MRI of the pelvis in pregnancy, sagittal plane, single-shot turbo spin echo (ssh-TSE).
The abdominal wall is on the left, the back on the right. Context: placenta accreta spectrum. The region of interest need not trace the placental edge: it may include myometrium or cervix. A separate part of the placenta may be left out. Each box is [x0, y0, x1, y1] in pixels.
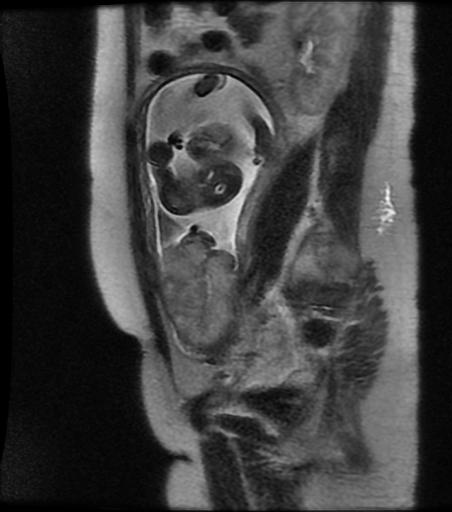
Measurements: The region of interest for placenta accreta spans about 20% of the picture's height. At its thickest the region measures about 65% of its long extent.
Region of interest for placenta accreta: box [156, 238, 240, 353].